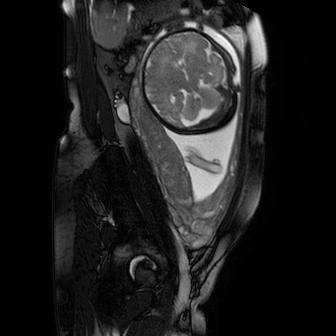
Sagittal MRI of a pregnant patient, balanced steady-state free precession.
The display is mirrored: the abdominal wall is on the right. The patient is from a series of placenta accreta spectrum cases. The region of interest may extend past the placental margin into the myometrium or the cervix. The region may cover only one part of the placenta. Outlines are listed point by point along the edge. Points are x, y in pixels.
Placental region of interest: outline (134, 71) (129, 91) (135, 132) (148, 154) (170, 206) (170, 213) (175, 214) (192, 202) (187, 170) (174, 142) (147, 110).
The region spans about 45% of the picture's height. At its thickest the region measures about 20% of its long extent.